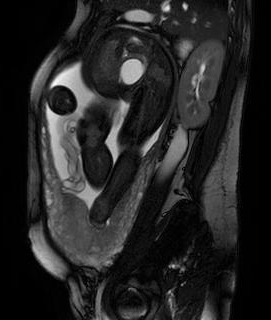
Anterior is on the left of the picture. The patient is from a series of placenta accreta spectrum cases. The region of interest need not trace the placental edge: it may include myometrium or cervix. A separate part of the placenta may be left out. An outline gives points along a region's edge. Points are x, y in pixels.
MRI of the pelvis in pregnancy, sagittal plane, BTFE (balanced gradient echo).
From top to bottom the placental region of interest covers roughly 30% of the picture.
Position of the placental region of interest: outline 145,179 147,185 116,257 105,267 73,264 55,243 49,222 58,197 71,194 79,199 85,206 86,223 94,231 103,231 127,191.